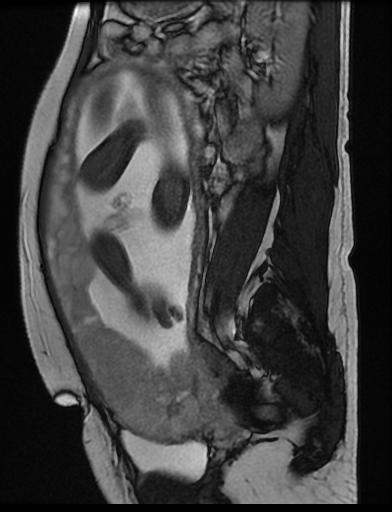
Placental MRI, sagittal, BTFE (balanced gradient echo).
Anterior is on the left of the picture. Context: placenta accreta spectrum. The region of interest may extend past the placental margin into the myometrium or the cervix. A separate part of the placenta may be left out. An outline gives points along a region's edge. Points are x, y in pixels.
Measurements: The placenta accreta region of interest fills about 8% of the picture.
Position of the placenta accreta region of interest: outline 72,240 91,253 84,294 98,321 140,349 156,369 165,371 174,354 201,342 232,360 222,397 244,435 229,451 206,446 201,437 181,444 152,441 115,418 81,366 48,277 53,252.